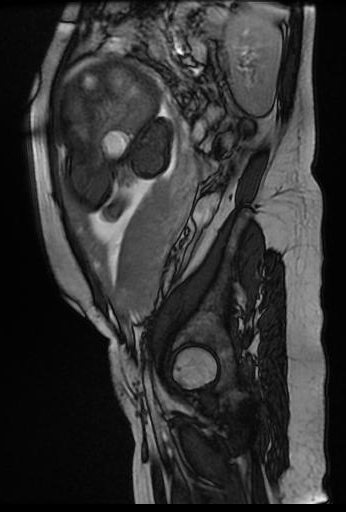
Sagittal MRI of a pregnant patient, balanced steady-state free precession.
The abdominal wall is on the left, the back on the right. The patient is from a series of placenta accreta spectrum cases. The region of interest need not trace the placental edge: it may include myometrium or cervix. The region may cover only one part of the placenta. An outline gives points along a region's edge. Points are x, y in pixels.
Region of interest for placenta accreta: outline (59, 173) (88, 218) (91, 233) (104, 253) (106, 278) (112, 287) (117, 278) (127, 229) (138, 207) (163, 180) (189, 179) (193, 190) (190, 209) (167, 255) (149, 317) (135, 322) (118, 309) (103, 290) (68, 219) (59, 190).
Measurements: The region fills about 5% of the picture.